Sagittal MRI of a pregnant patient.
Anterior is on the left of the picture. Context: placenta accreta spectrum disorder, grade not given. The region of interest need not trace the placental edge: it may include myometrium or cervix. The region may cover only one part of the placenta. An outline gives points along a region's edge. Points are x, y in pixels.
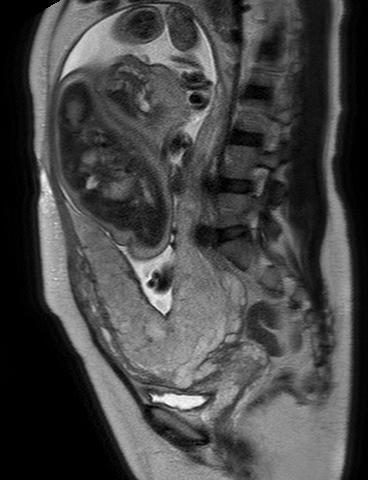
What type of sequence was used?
Single-shot turbo spin echo (ssh-TSE).
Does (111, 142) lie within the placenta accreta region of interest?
No, it is outside.
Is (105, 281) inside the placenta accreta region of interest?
Yes, it lies within the region.
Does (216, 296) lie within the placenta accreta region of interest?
Yes, it lies within the region.
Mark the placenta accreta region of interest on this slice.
Placenta accreta region of interest: outline (221, 85) (224, 109) (199, 217) (208, 240) (244, 282) (243, 327) (217, 372) (202, 383) (178, 388) (144, 382) (128, 376) (107, 347) (73, 279) (76, 244) (66, 200) (106, 236) (144, 299) (164, 317) (175, 295) (178, 210) (188, 167).